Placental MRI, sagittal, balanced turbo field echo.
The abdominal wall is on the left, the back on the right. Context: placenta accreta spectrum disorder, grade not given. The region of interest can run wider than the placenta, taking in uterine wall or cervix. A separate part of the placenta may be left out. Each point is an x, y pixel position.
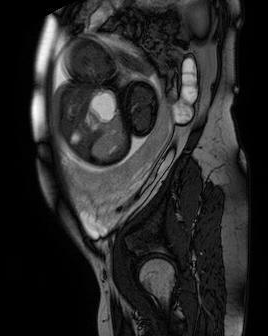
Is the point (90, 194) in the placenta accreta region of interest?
Yes, it is inside.
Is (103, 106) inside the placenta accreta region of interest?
No, it is outside.